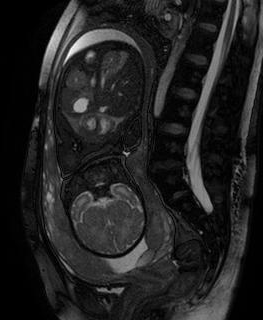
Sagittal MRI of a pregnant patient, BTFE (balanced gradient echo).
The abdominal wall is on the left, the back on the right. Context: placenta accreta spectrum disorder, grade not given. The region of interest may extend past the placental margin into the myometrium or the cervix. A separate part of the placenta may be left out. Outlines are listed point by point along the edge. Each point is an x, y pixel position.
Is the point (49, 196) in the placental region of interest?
Yes, it is inside.
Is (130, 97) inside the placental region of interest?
No, it lies outside the region.
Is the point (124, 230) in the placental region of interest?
No.
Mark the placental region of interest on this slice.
Placental region of interest: outline (49, 120) (55, 148) (59, 204) (73, 242) (84, 255) (105, 263) (117, 276) (131, 271) (147, 247) (146, 194) (126, 161) (138, 147) (144, 127) (147, 137) (145, 174) (173, 219) (170, 250) (153, 264) (168, 261) (171, 263) (175, 273) (165, 287) (157, 289) (134, 283) (102, 285) (82, 281) (63, 268) (44, 230) (40, 215) (42, 137).